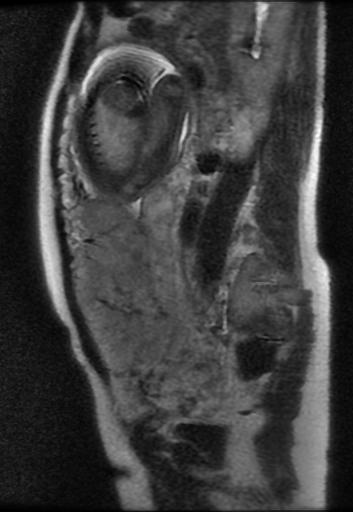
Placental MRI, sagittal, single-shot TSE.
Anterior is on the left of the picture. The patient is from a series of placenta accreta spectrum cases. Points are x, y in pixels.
{"paraspinal muscle": "(299, 124)", "iliopsoas muscle": "(228, 194) and (210, 262)", "placenta": "(164, 205) and (139, 268)", "hip bone": "(257, 355)", "gluteal muscle": "(280, 402)", "hip or thigh muscle": "(173, 476)"}